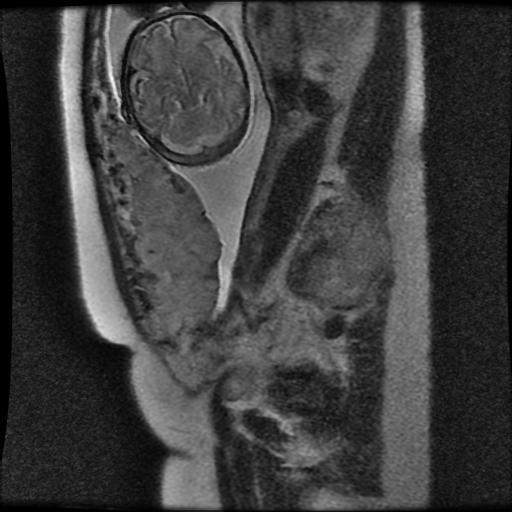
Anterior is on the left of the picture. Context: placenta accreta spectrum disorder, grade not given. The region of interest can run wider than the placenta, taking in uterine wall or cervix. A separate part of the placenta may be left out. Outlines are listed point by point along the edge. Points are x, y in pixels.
Sagittal MRI of the gravid uterus, single-shot turbo spin echo.
Placental region of interest: outline 110,92 128,130 187,185 221,237 217,299 192,346 167,346 150,336 132,298 101,174.
From top to bottom the region covers roughly 50% of the picture.